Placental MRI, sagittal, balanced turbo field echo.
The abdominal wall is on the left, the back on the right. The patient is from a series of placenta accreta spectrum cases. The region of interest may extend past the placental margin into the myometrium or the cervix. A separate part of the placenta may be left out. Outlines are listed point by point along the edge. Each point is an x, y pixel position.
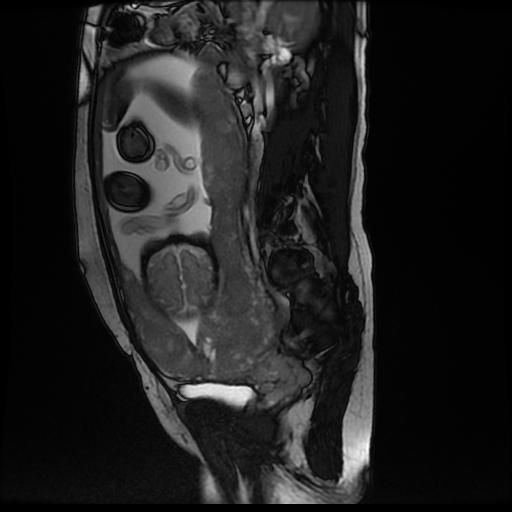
Region of interest for placenta accreta: outline 205,66 223,82 243,121 249,165 240,218 250,258 274,309 276,349 300,360 310,373 308,382 298,388 260,393 251,384 167,376 139,343 124,308 117,272 121,267 160,315 195,348 203,322 217,300 222,276 212,238 217,215 204,183 202,127 194,95 196,74.
The region spans about 65% of the picture's height.